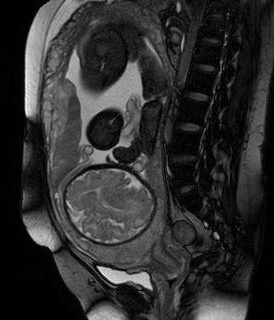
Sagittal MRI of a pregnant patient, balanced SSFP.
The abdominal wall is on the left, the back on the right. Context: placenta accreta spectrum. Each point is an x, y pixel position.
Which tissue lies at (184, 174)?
Maternal vertebral body.
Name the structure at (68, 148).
Placenta.
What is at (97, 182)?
Fetal brain.